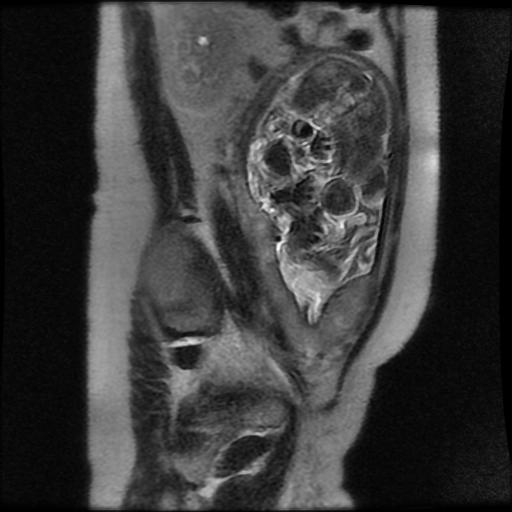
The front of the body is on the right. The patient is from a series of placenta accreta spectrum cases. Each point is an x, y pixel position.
Sagittal MRI of a pregnant patient, single-shot TSE.
{"maternal bowel": "(259, 36)", "maternal kidney": "(178, 37)", "iliopsoas muscle": "(217, 123)", "subcutaneous fat": "(123, 198), (116, 262), (108, 362) and (113, 438)", "placenta": "(290, 316)"}